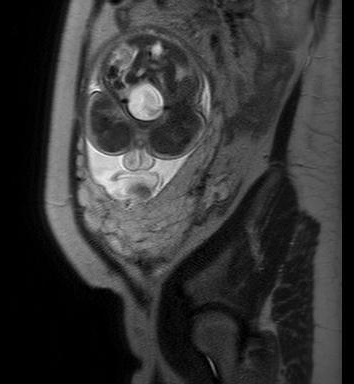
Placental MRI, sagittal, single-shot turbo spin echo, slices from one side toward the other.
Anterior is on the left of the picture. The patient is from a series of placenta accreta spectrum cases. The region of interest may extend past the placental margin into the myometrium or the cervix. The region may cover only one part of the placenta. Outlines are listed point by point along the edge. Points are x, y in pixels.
Image 1: region of interest for placenta accreta, outline 218,112 222,132 172,253 143,261 115,251 86,229 76,189 83,170 106,197 122,208 135,207 168,185 198,148.
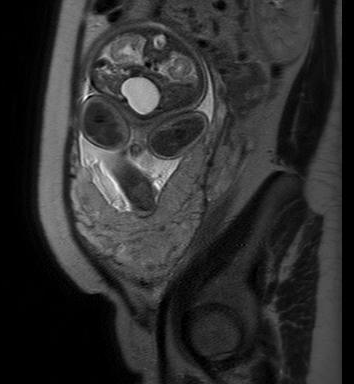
Image 2: region of interest, outline 212,135 217,142 204,207 189,242 167,272 151,281 129,277 79,236 69,190 77,166 86,167 89,180 112,209 147,218 158,208 179,163.
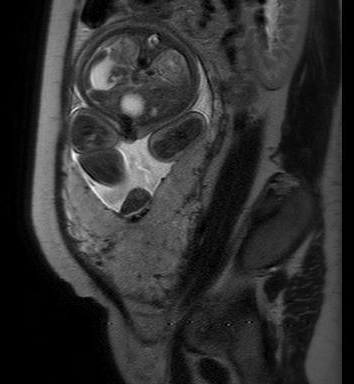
Image 3: region of interest, outline 218,124 197,195 198,214 170,297 156,305 130,299 69,240 62,197 69,161 108,211 135,221 143,218 177,163.
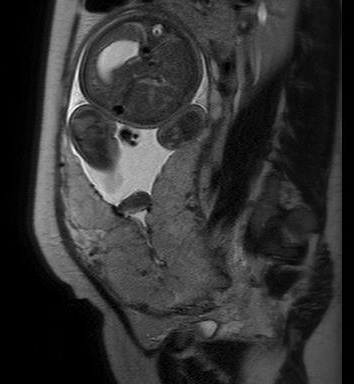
Image 4: region of interest, outline 209,132 196,184 197,209 225,283 217,285 207,308 160,314 142,310 96,276 74,246 63,220 62,149 81,168 97,198 137,227 151,258 162,265 147,224 156,179 177,148.
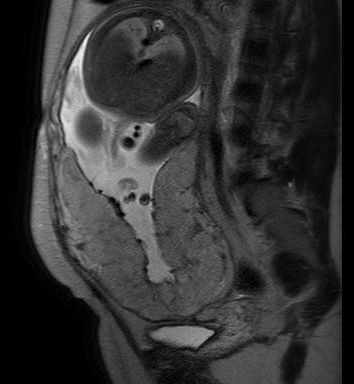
Image 5: region of interest, outline 199,138 199,194 233,261 233,287 223,298 252,304 253,320 240,328 210,321 153,324 124,307 71,254 55,213 53,175 56,156 64,147 140,246 143,275 152,285 174,285 178,277 157,238 155,180 171,156.
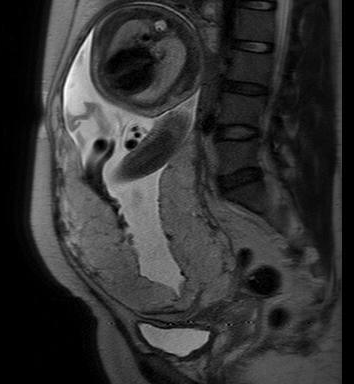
Image 6: region of interest, outline 194,131 204,200 232,249 235,294 255,297 261,306 255,335 235,336 218,325 150,319 132,312 77,263 56,221 57,167 67,143 87,187 112,210 117,234 133,251 138,274 180,296 186,280 162,226 159,184 164,169.
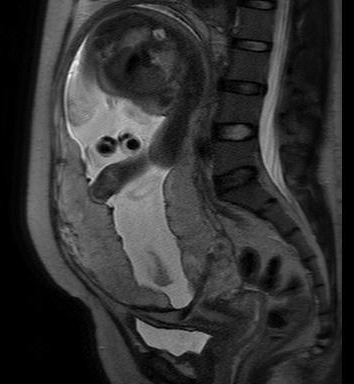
Image 7: region of interest, outline 66,133 79,150 87,195 106,207 136,287 162,294 171,308 190,303 194,287 169,224 165,179 194,150 210,205 233,247 239,287 258,291 261,297 264,314 255,331 235,335 152,320 116,301 77,267 57,224 54,198 55,162.
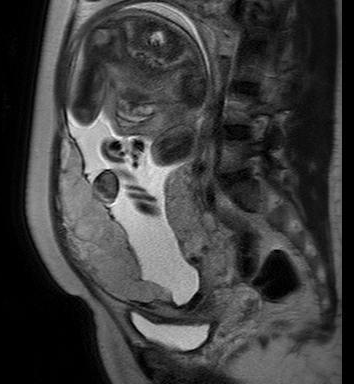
Image 8: region of interest, outline 66,134 82,157 81,173 92,194 123,230 138,279 163,288 176,305 191,299 201,273 186,261 167,217 166,179 202,161 207,210 230,229 236,281 255,291 252,310 230,321 188,321 119,300 99,285 70,257 60,228 56,184.
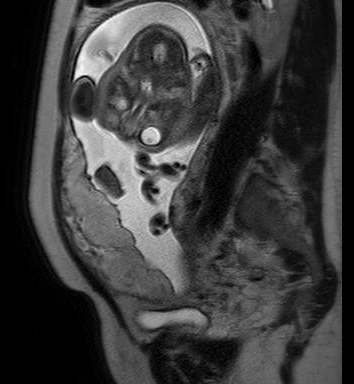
Image 9: region of interest, outline 68,124 80,143 82,169 94,190 114,210 122,228 133,234 147,270 165,276 177,299 160,303 109,287 72,242 59,203 61,145.
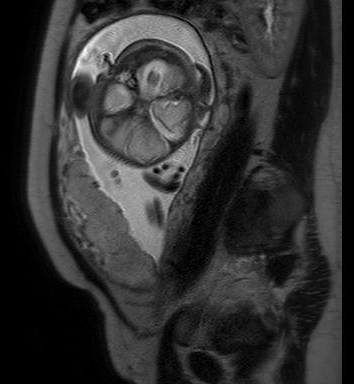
Image 10: region of interest, outline 69,132 77,134 93,186 116,205 135,248 153,263 154,288 131,288 107,279 82,256 67,232 55,161.
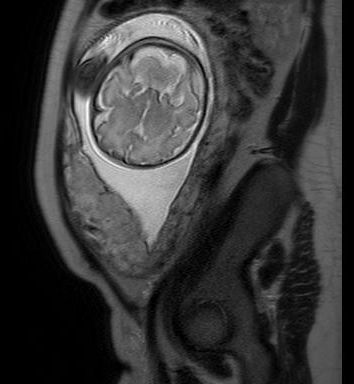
Image 11: region of interest, outline 72,150 78,150 86,158 95,175 111,192 120,196 134,218 138,233 150,253 145,271 129,278 105,261 71,217 66,206 63,172 64,160.
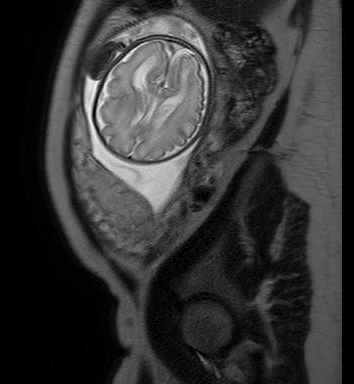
Image 12: region of interest, outline 82,158 89,158 147,202 154,233 143,250 126,251 90,221 70,173.